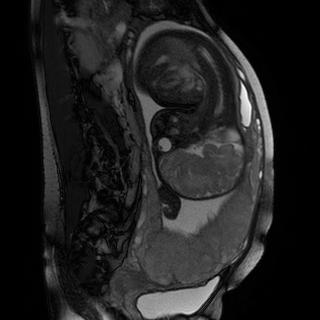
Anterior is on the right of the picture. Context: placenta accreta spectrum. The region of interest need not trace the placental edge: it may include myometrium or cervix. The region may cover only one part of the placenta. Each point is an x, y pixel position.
Sagittal MRI of a pregnant patient, balanced steady-state free precession.
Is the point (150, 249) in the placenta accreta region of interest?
Yes, it is inside.
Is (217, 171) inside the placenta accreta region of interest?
No, it lies outside the region.